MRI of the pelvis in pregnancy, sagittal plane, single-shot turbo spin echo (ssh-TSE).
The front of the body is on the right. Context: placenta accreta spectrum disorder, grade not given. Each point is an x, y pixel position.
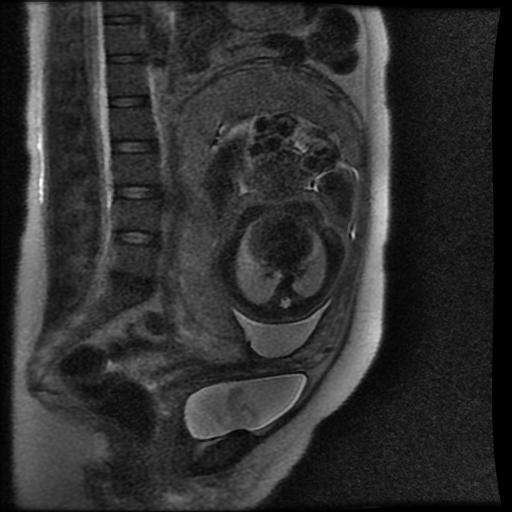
Position of the maternal vertebral body: (124, 80).
Position of the placenta: (194, 120).
Position of the cervix: (196, 370).
Position of the maternal bladder: (263, 399).